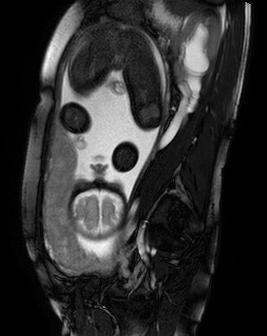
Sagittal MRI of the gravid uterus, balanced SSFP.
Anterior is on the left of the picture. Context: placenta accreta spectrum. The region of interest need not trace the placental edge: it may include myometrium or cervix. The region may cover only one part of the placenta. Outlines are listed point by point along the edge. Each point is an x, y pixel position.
Position of the region of interest for placenta accreta: outline 54,114 67,135 74,161 70,175 66,212 83,251 94,259 115,260 105,272 64,273 51,260 45,249 45,174 49,135.
The region spans about 50% of the picture's height. It is at most about 20% as thick as it is long.